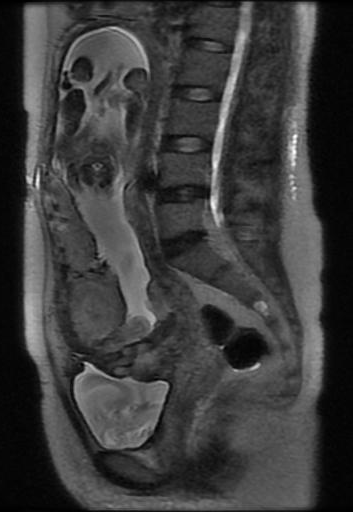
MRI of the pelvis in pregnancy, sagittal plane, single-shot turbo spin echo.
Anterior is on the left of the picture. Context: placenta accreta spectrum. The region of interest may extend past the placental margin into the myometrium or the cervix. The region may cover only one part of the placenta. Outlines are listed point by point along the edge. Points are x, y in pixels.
The placental region of interest takes up about 9% of the picture's area.
Position of the placental region of interest: outline (49, 168) (60, 177) (96, 245) (101, 265) (110, 266) (115, 275) (125, 320) (142, 318) (154, 326) (151, 273) (122, 194) (133, 185) (145, 195) (154, 244) (164, 264) (187, 288) (206, 337) (203, 348) (171, 376) (142, 383) (128, 375) (116, 377) (94, 366) (87, 357) (77, 358) (65, 342) (55, 315) (52, 249) (42, 209).